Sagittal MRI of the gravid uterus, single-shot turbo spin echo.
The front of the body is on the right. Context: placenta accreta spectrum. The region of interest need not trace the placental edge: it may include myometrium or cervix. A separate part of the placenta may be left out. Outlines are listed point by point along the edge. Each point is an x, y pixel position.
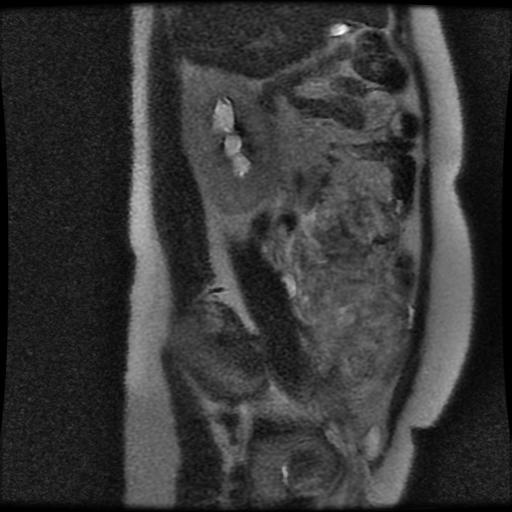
Placental region of interest: outline 375,159 350,161 323,179 285,257 306,346 319,374 337,384 371,381 387,370 403,328 403,293 388,258 393,211.
The region takes up about 8% of the picture's area.